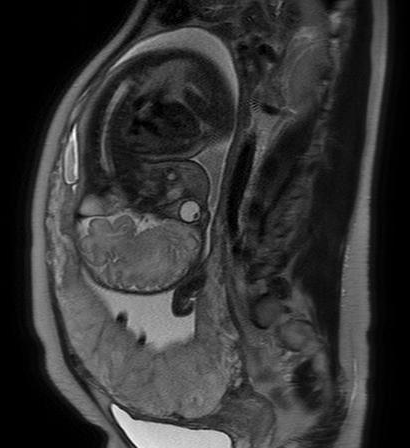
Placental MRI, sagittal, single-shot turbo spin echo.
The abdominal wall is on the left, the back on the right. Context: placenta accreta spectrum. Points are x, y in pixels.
Position of the maternal kidney: (294, 98).
Position of the paraspinal muscle: (346, 131), (325, 228) and (326, 313).
Position of the fetal trunk: (125, 154).
Position of the iliopsoas muscle: (282, 167).
Position of the amniotic fluid: (150, 315).
Position of the placenta: (212, 358).